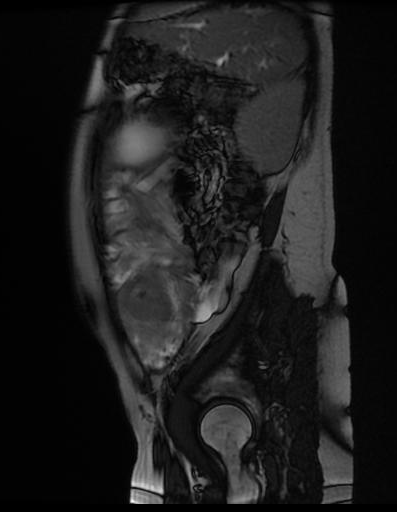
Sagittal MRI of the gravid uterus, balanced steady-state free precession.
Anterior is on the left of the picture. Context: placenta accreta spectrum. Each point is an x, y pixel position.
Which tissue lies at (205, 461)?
Hip or thigh muscle.
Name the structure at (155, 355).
Placenta.
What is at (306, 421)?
Gluteal muscle.
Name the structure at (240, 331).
Iliopsoas muscle.
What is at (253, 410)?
Hip bone.